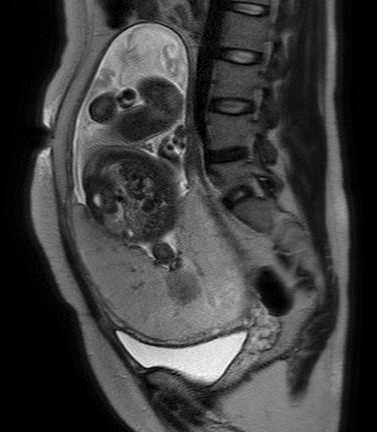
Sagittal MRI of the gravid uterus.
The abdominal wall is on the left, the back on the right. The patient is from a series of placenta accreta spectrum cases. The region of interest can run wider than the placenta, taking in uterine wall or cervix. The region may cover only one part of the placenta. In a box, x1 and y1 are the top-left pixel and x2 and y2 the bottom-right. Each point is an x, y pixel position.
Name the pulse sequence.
Single-shot turbo spin echo.
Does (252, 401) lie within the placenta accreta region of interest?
No, it lies outside the region.
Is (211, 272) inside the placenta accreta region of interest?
Yes, it is inside.
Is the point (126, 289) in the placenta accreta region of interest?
Yes, it lies within the region.
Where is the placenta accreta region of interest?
Placenta accreta region of interest: box x1=66 y1=196 x2=249 y2=345.